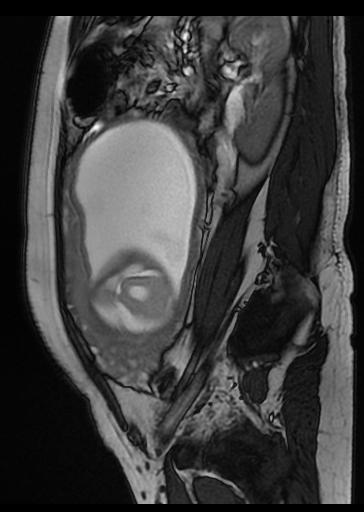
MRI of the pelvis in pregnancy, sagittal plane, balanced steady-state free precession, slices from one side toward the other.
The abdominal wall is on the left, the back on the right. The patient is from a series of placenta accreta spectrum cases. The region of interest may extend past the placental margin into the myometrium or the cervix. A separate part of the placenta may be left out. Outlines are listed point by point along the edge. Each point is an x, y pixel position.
Image 1: region of interest for placenta accreta, outline 64,203 72,204 79,227 79,248 84,269 84,303 93,327 119,341 140,341 167,331 184,311 176,330 156,357 151,373 145,379 122,383 105,373 75,322 65,281 62,237.
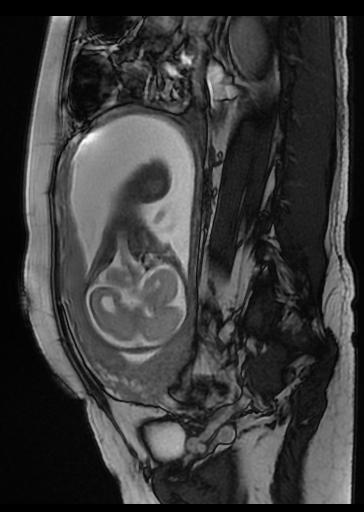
Image 2: region of interest, outline 72,234 83,255 84,317 101,343 110,352 123,356 127,363 141,363 162,350 184,328 193,304 195,329 190,358 160,398 151,402 120,399 98,383 79,357 66,325 62,303 62,268.
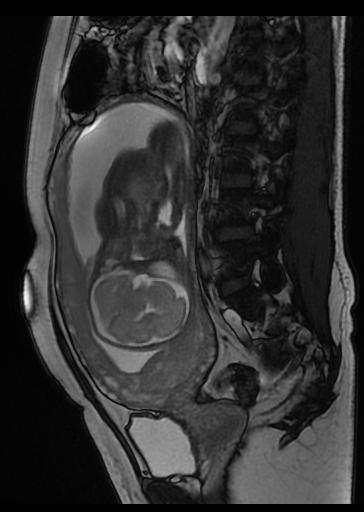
Image 3: region of interest, outline 64,158 68,167 65,208 85,272 83,303 88,329 117,369 137,373 172,347 192,325 201,306 200,293 217,344 210,367 185,405 162,411 116,402 93,384 71,346 55,289 56,230 48,205 48,185.
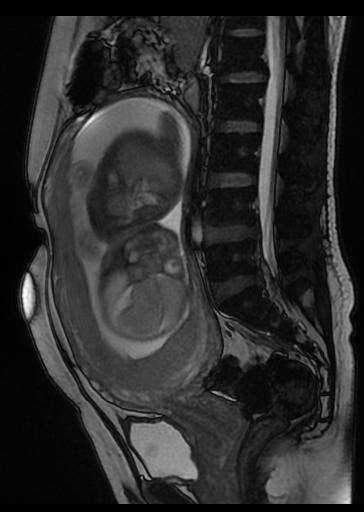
Image 4: region of interest, outline 69,152 70,230 101,337 119,353 148,355 182,328 205,292 222,344 201,384 242,422 227,457 198,449 165,415 107,401 73,356 54,300 52,237 42,197 44,177.
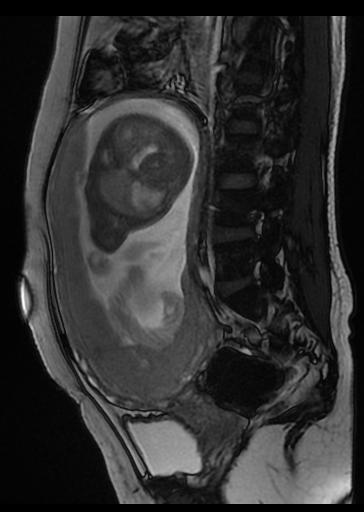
Image 5: region of interest, outline 84,112 85,146 74,185 87,298 100,302 105,323 119,345 160,351 185,318 184,272 192,258 215,319 217,341 210,361 167,410 114,405 93,388 64,334 45,186 66,125.
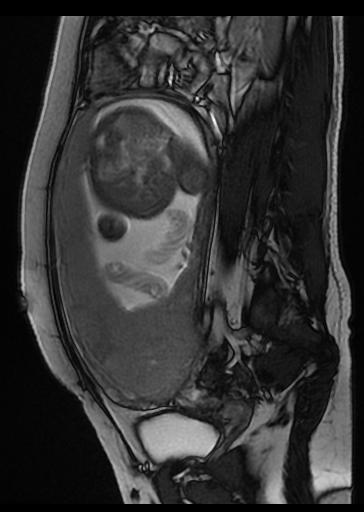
Image 6: region of interest, outline 90,106 80,159 84,201 96,267 112,293 132,308 166,300 198,250 199,351 182,390 164,406 112,402 85,366 60,309 52,258 54,182 71,130.
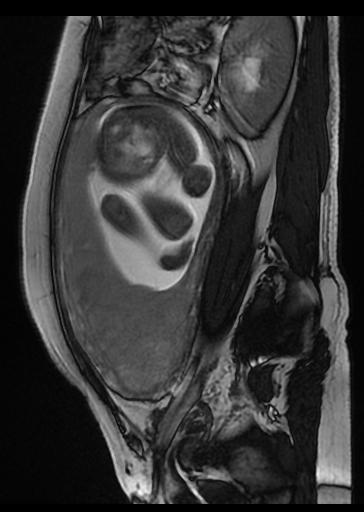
Image 7: region of interest, outline 96,111 89,206 131,286 168,289 207,251 186,361 159,398 131,398 104,386 72,328 61,286 56,205 63,164 76,133.
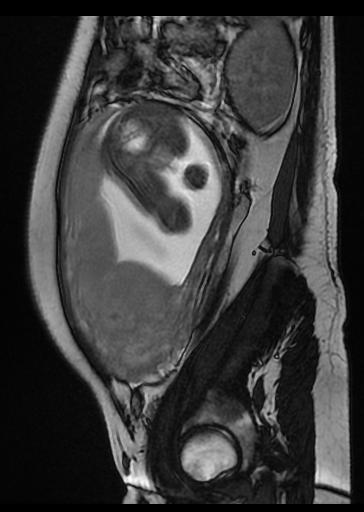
Image 8: region of interest, outline 110,110 96,141 101,155 100,199 109,221 115,265 159,284 182,286 194,275 206,246 212,243 194,301 189,342 179,362 154,383 134,385 107,367 80,330 65,279 63,164 73,136 88,120.
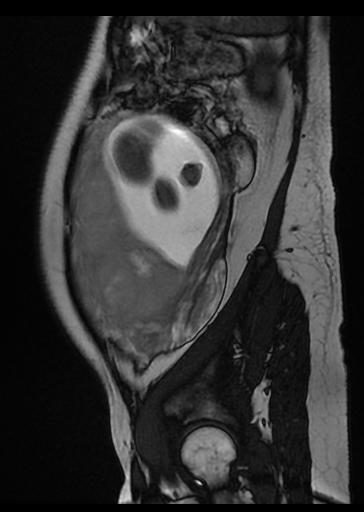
Image 9: region of interest, outline 114,121 100,151 123,223 136,240 188,267 192,287 192,326 143,367 95,316 74,269 69,211 88,134.
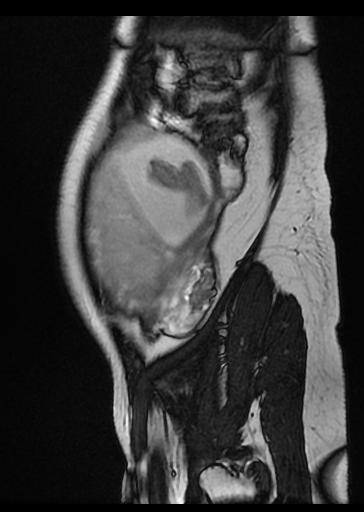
Image 10: region of interest, outline 117,156 129,200 179,257 163,288 135,307 108,290 87,221 94,182 107,159.